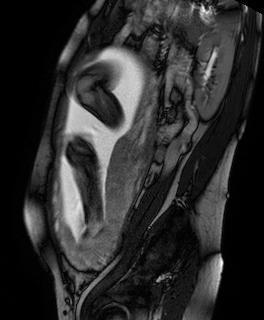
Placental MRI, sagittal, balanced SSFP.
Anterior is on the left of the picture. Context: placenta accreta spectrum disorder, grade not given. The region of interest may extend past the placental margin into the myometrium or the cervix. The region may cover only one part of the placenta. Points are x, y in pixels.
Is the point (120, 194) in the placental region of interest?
Yes, it lies within the region.
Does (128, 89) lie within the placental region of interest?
No.
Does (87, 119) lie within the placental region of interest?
No, it is outside.